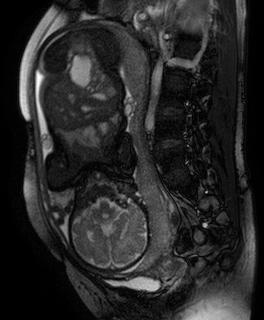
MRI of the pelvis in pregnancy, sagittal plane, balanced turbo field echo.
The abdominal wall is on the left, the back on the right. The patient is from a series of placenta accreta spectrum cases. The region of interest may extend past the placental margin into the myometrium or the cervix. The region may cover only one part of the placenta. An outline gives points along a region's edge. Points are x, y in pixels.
Measurements: From top to bottom the placental region of interest covers roughly 80% of the picture. At its thickest the region measures about 10% of its long extent.
Placental region of interest: outline 103,21 127,25 147,46 152,63 144,128 157,174 181,216 172,250 175,255 184,259 184,271 180,276 170,279 134,273 145,258 152,240 150,210 138,187 139,155 130,134 130,124 137,105 126,79 120,41 101,22.